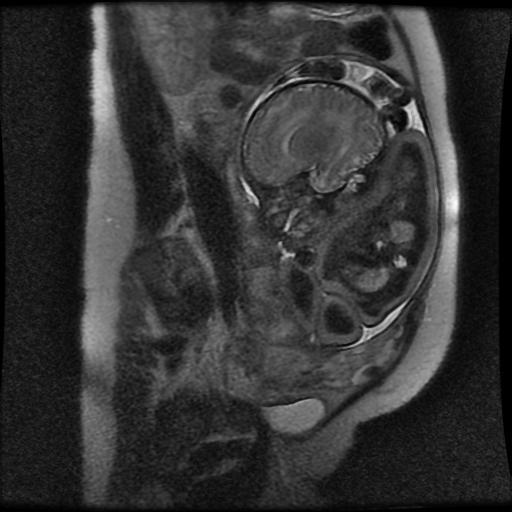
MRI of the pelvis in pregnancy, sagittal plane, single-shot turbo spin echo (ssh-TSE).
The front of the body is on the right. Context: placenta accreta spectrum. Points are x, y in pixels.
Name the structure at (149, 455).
Gluteal muscle.
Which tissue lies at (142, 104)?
Paraspinal muscle.
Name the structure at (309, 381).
Placenta.
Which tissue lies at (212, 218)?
Iliopsoas muscle.
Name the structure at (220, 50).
Maternal bowel.